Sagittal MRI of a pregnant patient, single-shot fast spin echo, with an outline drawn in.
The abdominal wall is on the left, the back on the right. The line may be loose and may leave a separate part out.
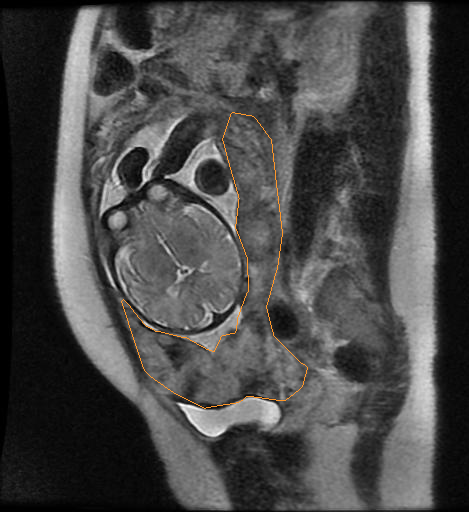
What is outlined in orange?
The region of interest for placenta accreta. It spans about 55% of the picture's height. It takes up about 7% of the picture's area.